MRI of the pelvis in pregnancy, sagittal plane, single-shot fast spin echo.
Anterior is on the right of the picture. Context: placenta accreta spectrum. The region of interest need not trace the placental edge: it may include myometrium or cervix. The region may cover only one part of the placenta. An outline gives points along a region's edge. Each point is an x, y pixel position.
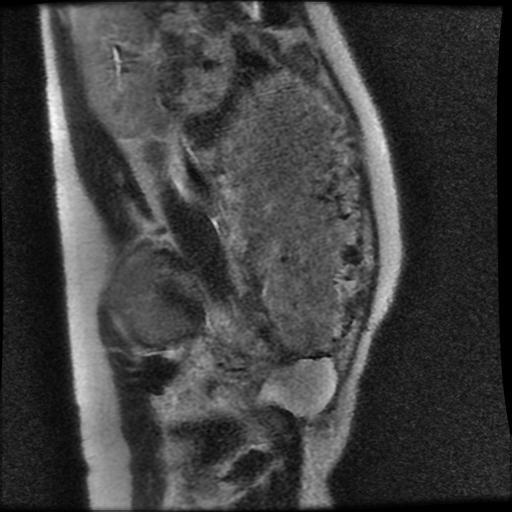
Region of interest for placenta accreta: outline (286, 69) (258, 85) (223, 138) (223, 212) (273, 361) (290, 363) (322, 357) (357, 313) (368, 267) (368, 218) (347, 125) (318, 86).
From top to bottom the region covers roughly 55% of the picture. At its thickest the region measures about 50% of its long extent.